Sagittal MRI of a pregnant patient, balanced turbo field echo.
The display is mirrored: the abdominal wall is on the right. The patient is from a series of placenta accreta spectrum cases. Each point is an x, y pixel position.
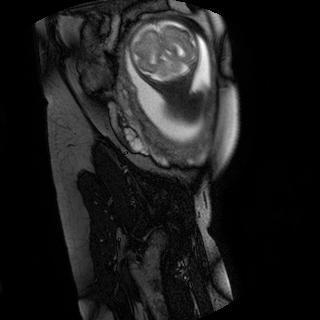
Position of the fetal brain: (142, 49).
Position of the maternal bowel: (96, 74).
Position of the subcutaneous fat: (65, 108) and (69, 163).
Position of the placenta: (159, 140) and (200, 143).
Position of the gluteal muscle: (97, 188) and (104, 264).
Position of the hip or thigh muscle: (198, 291).